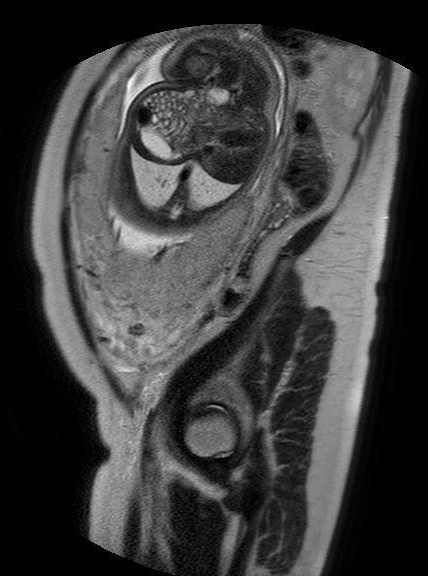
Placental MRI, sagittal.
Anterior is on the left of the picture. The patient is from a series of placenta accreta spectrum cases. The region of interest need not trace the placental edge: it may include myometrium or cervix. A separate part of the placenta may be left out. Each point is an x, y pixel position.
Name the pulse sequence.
Single-shot TSE.
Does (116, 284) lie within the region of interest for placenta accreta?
Yes, it is inside.
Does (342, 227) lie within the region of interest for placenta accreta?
No, it lies outside the region.
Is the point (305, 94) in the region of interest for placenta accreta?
No.